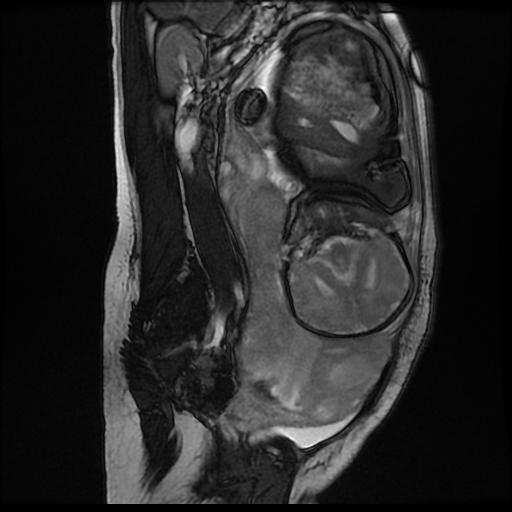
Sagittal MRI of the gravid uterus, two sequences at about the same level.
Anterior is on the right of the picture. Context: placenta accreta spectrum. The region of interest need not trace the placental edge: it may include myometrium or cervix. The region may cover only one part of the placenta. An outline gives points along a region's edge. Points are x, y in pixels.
Image 1, balanced steady-state free precession: region of interest for placenta accreta, outline 233,133 221,148 217,186 247,269 248,311 237,341 241,385 226,417 233,431 245,435 277,426 329,425 351,412 392,362 392,335 323,339 292,324 275,257 282,195 265,183 250,144.
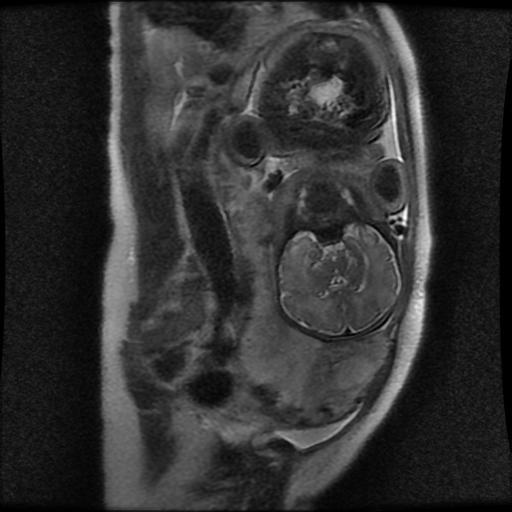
Image 2, single-shot turbo spin echo: region of interest, outline 236,184 229,210 243,257 237,322 243,392 269,421 306,427 333,421 356,409 388,363 392,340 383,332 347,347 319,343 279,317 262,246 264,202.